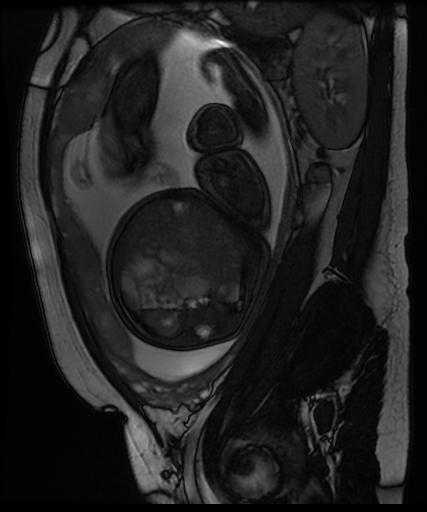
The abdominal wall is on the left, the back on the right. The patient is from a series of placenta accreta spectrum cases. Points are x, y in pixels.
Sagittal MRI of a pregnant patient, BTFE (balanced gradient echo).
Amniotic fluid: (185, 89).
Maternal kidney: (347, 112).
Fetal brain: (205, 216) and (177, 261).
Placenta: (80, 257) and (115, 335).
Iliopsoas muscle: (286, 292).